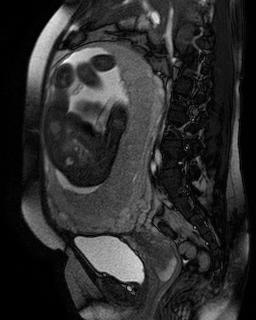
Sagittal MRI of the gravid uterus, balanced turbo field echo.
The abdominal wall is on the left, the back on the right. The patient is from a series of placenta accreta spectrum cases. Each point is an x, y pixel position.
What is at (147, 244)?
Cervix.
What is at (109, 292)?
Pubic bone.
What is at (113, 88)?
Amniotic fluid.
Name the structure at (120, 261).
Maternal bladder.
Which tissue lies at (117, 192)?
Placenta.